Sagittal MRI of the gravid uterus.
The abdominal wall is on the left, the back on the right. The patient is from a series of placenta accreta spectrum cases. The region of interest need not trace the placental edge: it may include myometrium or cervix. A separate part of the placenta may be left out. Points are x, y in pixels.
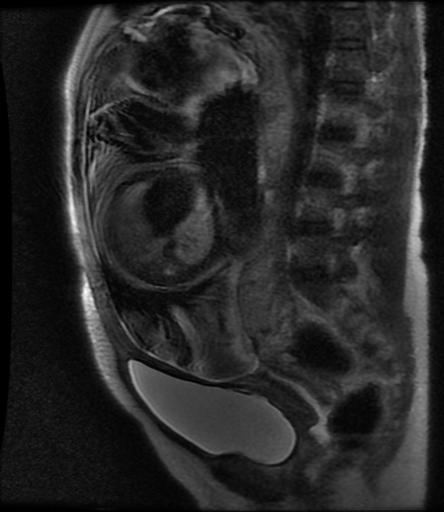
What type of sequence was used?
Single-shot fast spin echo.
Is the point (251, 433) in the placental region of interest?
No, it lies outside the region.
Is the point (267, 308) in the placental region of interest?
Yes.